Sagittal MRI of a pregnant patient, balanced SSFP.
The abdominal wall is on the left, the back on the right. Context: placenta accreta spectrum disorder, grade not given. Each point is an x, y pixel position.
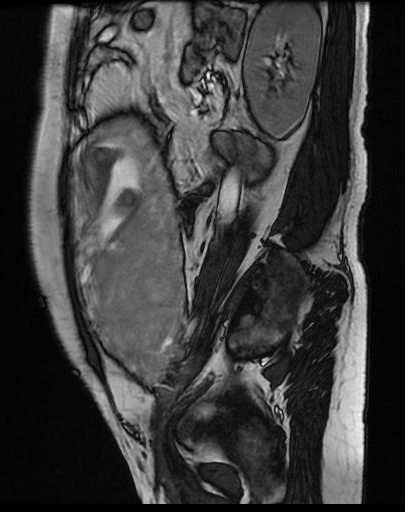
Maternal kidney: (261, 45).
Paraspinal muscle: (330, 106) and (320, 174).
Maternal bowel: (190, 141).
Placenta: (104, 271).
Hip bone: (277, 314).
Gluteal muscle: (310, 368).
Subcutaneous fat: (339, 439).